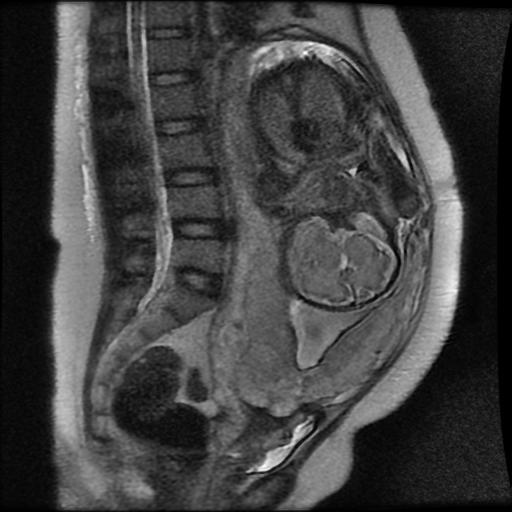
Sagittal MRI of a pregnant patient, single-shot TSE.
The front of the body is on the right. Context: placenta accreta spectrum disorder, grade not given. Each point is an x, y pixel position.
Maternal vertebral body: (179, 100).
Subcutaneous fat: (85, 248) and (322, 468).
Rectum or sigmoid colon: (142, 407).